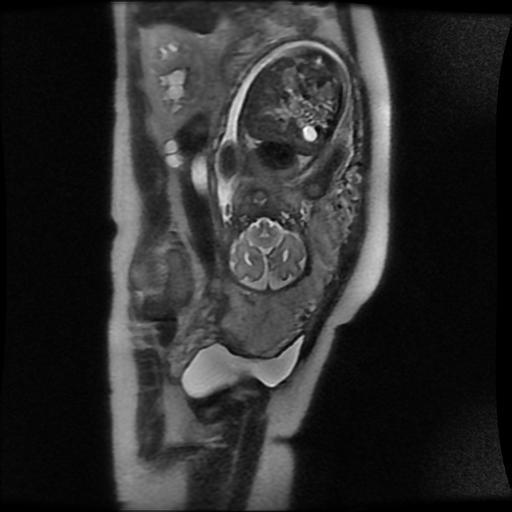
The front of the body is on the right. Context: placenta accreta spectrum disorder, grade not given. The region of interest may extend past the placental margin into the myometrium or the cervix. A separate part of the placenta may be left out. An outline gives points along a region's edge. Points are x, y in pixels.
MRI of the pelvis in pregnancy, sagittal plane, two sequences at about the same level.
Image 1, single-shot turbo spin echo (ssh-TSE): placental region of interest, outline (356, 159) (335, 189) (312, 210) (308, 229) (311, 265) (307, 276) (290, 290) (266, 299) (250, 299) (237, 292) (228, 278) (216, 235) (205, 305) (206, 328) (233, 353) (262, 358) (279, 353) (318, 309) (341, 268) (357, 186).
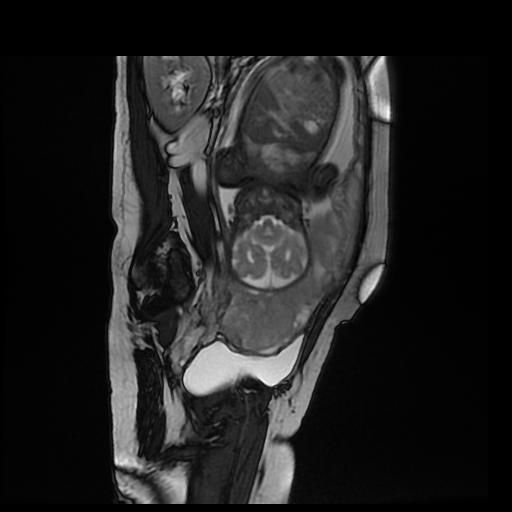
Image 2, BTFE (balanced gradient echo): region of interest, outline (354, 164) (339, 181) (329, 206) (310, 221) (313, 257) (307, 273) (278, 293) (253, 294) (237, 288) (224, 269) (189, 312) (171, 352) (173, 362) (191, 357) (212, 340) (230, 351) (256, 356) (276, 355) (295, 340) (310, 313) (333, 288) (351, 250) (365, 192) (365, 182).